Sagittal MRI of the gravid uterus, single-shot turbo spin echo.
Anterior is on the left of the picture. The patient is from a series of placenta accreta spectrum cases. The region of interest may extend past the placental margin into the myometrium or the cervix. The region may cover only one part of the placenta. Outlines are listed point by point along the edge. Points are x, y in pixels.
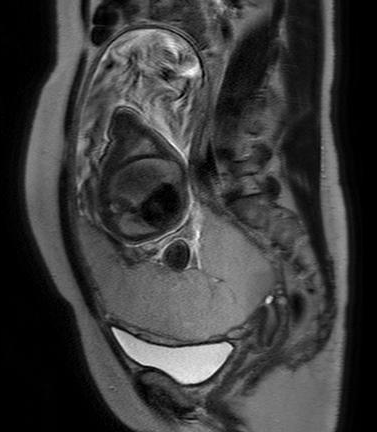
From top to bottom the region of interest for placenta accreta covers roughly 35% of the picture. It fills about 12% of the picture.
Position of the region of interest for placenta accreta: outline 217,196 229,213 261,231 279,258 286,311 280,340 269,351 254,351 251,330 240,337 173,346 138,337 111,319 80,257 75,220 82,216 115,246 124,263 141,260 181,273 202,270 199,248 206,204.